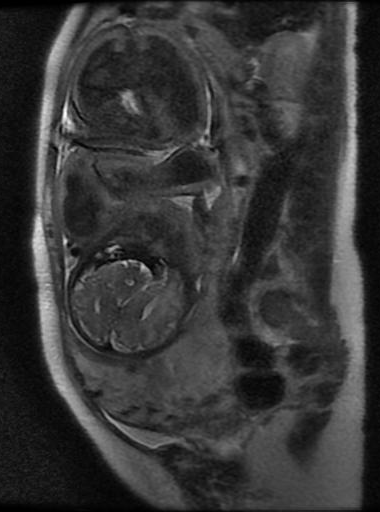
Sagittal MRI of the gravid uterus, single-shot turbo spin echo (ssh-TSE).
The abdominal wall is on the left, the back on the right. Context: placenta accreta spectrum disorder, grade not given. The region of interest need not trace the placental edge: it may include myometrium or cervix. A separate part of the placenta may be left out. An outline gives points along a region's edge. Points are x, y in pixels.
- The placenta accreta region of interest fills about 8% of the picture.
Position of the placenta accreta region of interest: outline 227,189 237,213 228,251 218,270 216,296 219,327 231,352 230,412 218,427 197,431 162,433 133,428 108,415 88,396 72,368 65,323 103,356 147,359 160,353 176,339 201,301 203,273 211,264 216,243 214,204.